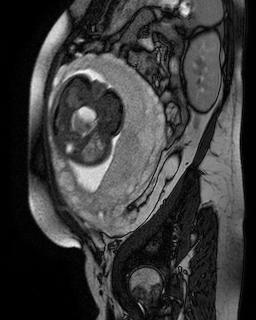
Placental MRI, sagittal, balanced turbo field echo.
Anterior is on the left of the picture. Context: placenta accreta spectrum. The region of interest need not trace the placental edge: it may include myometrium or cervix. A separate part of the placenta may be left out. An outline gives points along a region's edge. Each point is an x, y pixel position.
Position of the placenta accreta region of interest: outline 108,52 131,66 157,93 163,109 165,143 144,190 106,223 86,224 61,197 78,189 94,193 117,148 127,112 124,96 95,67 82,67 87,56.
- The region spans about 55% of the picture's height.
- It is at most about 25% as thick as it is long.